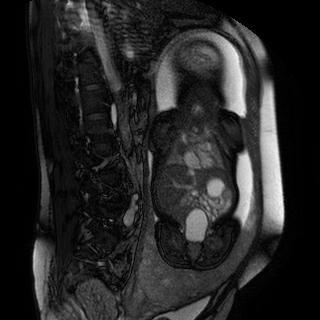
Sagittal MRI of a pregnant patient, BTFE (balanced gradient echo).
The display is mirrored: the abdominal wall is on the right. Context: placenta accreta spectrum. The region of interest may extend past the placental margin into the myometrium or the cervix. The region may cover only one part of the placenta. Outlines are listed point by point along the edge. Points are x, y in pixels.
Measurements: From top to bottom the placenta accreta region of interest covers roughly 40% of the picture. It takes up about 5% of the picture's area.
Position of the placenta accreta region of interest: outline 144,189 142,223 126,299 127,309 132,314 152,316 186,305 212,291 230,273 251,237 255,223 255,199 253,191 254,210 228,261 214,271 195,273 168,265 158,254 152,215.